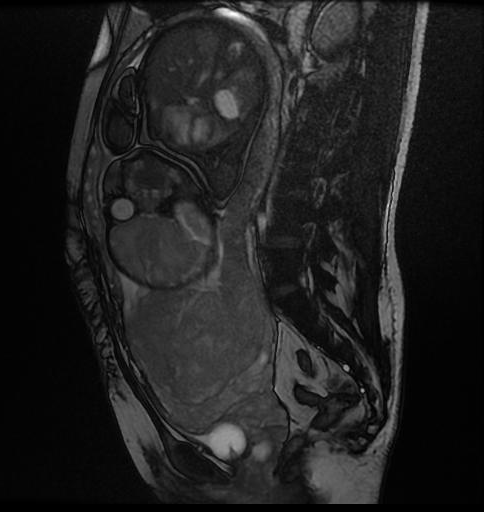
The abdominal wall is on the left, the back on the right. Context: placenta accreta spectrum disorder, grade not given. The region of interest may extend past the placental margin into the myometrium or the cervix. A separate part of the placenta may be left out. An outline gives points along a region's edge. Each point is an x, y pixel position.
Sagittal MRI of a pregnant patient, balanced steady-state free precession.
Measurements: The placental region of interest fills about 9% of the picture.
Placental region of interest: outline (261, 173) (267, 182) (254, 214) (255, 248) (259, 277) (278, 319) (272, 394) (286, 415) (285, 438) (272, 440) (226, 420) (196, 431) (167, 417) (131, 365) (122, 333) (125, 314) (140, 298) (218, 290) (226, 208).